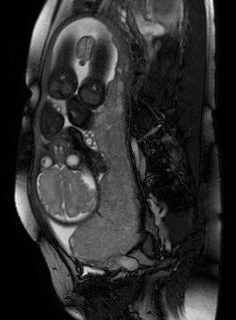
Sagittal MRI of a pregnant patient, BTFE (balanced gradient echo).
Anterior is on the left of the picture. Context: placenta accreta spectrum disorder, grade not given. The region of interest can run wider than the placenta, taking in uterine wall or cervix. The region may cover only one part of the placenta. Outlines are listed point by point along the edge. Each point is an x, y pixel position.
- The placenta accreta region of interest spans about 55% of the picture's height.
Position of the placenta accreta region of interest: outline 114,80 123,81 129,88 129,135 143,238 124,254 89,263 75,256 70,237 95,218 101,207 103,180 111,169 99,148 96,123 97,115 107,110 109,83.